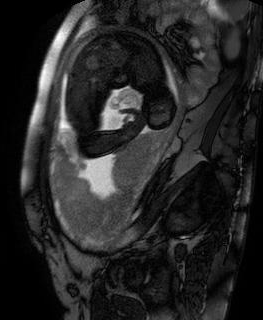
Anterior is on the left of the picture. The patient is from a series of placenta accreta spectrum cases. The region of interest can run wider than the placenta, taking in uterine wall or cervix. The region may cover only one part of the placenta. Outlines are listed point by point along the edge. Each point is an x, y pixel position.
MRI of the pelvis in pregnancy, sagittal plane, balanced steady-state free precession.
- From top to bottom the placenta accreta region of interest covers roughly 35% of the picture.
- It fills about 9% of the picture.
Position of the placenta accreta region of interest: outline 170,133 171,140 132,211 120,244 92,249 73,242 53,214 48,171 52,141 75,166 73,176 86,182 87,193 98,202 119,194 116,162 126,145 140,136.